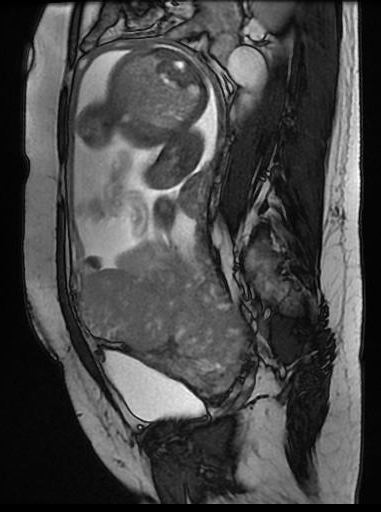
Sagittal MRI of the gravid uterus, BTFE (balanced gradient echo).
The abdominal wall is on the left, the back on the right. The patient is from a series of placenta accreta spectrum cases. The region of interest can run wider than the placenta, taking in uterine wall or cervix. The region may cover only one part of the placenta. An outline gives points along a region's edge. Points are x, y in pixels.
The placental region of interest spans about 45% of the picture's height. At its thickest the region measures about 50% of its long extent.
Position of the placental region of interest: outline 204,167 212,254 248,337 228,392 198,395 123,351 120,341 89,333 70,291 85,271 115,269 122,251 151,239 165,240 198,270 196,225 179,194 184,180.